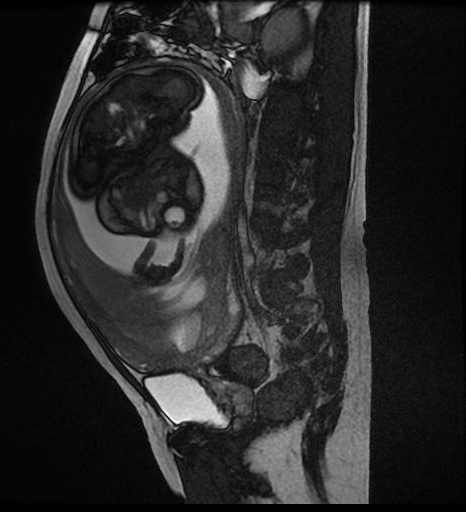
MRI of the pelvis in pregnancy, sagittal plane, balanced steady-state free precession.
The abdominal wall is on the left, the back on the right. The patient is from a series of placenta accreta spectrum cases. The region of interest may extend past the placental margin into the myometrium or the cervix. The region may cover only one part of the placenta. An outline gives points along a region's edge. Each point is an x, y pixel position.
The region of interest for placenta accreta fills about 7% of the picture.
Region of interest for placenta accreta: outline 210,81 225,82 238,98 247,141 231,264 240,320 221,354 204,367 146,373 136,370 113,348 68,285 54,254 49,207 54,179 60,172 60,194 89,252 125,275 138,277 148,294 172,314 172,346 187,351 199,341 207,287 199,246 227,209 231,185 220,95.